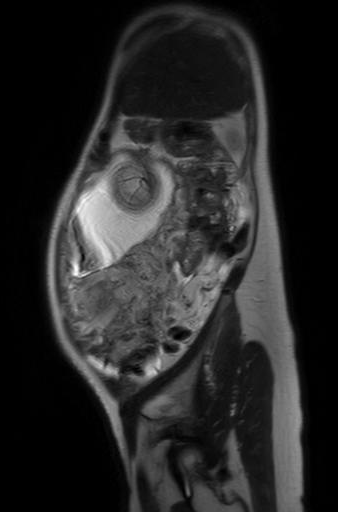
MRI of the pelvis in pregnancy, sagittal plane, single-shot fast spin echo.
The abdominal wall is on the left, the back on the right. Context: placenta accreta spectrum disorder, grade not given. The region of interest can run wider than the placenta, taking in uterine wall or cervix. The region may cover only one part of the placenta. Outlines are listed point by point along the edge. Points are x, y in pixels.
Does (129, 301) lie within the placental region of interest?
Yes, it is inside.
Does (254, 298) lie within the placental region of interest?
No, it lies outside the region.
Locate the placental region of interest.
Placental region of interest: outline 183,181 184,229 162,327 151,344 120,364 85,352 68,330 59,298 73,279 114,266 131,248 147,245.